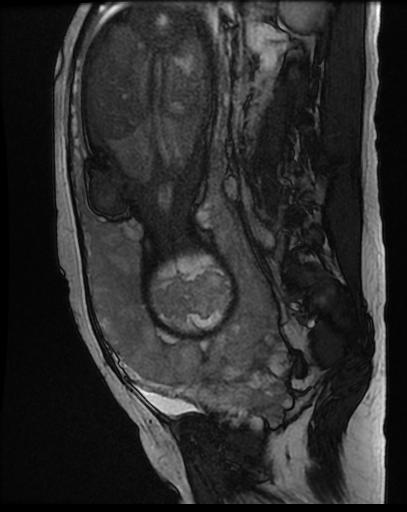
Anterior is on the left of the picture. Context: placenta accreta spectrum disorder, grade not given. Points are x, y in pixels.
Sagittal MRI of a pregnant patient, balanced steady-state free precession.
Position of the fetal trunk: (189, 122).
Position of the paraspinal muscle: (333, 154) and (341, 215).
Position of the fetal face or neck: (171, 229).
Position of the placenta: (97, 270) and (240, 346).
Position of the fetal brain: (177, 298).
Position of the subcutaneous fat: (361, 444).